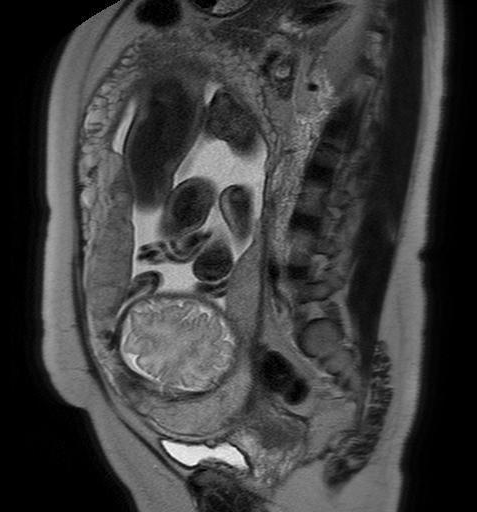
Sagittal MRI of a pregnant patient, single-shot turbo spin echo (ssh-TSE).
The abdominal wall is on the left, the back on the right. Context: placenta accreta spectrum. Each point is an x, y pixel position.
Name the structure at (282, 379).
Rectum or sigmoid colon.
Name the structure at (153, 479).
Subcutaneous fat.
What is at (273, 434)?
Cervix.